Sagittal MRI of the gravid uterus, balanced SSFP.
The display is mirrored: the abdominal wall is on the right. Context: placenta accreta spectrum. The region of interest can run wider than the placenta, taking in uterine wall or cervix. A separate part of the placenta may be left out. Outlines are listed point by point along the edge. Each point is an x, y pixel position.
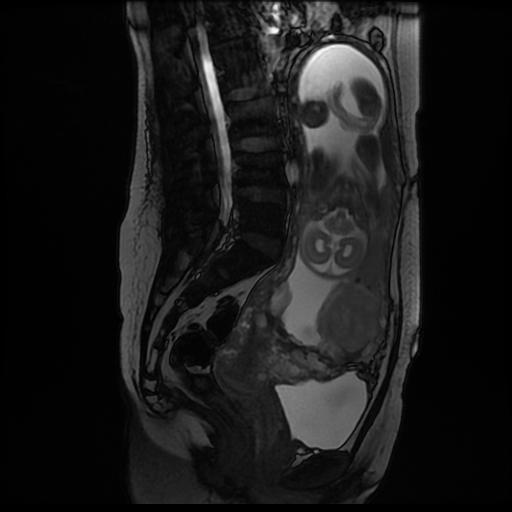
{"placental region of interest": "outline (388, 185) (377, 201) (361, 266) (327, 296) (319, 313) (319, 342) (307, 344) (292, 333) (287, 335) (281, 315) (288, 303) (286, 284) (304, 205) (304, 188) (293, 189) (282, 256) (245, 300) (216, 355) (224, 386) (241, 392) (275, 383) (331, 381) (347, 368) (356, 368) (371, 399) (385, 351) (391, 304) (389, 257) (401, 196) (400, 190)"}
The region fills about 7% of the picture. It spans about 40% of the picture's height.